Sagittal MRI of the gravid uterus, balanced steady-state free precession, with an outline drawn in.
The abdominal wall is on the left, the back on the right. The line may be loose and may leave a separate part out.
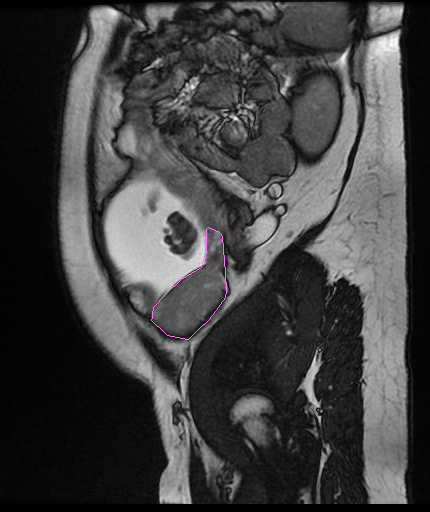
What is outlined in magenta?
The placenta accreta region of interest. At its thickest the region measures about 40% of its long extent. From top to bottom the region covers roughly 20% of the picture.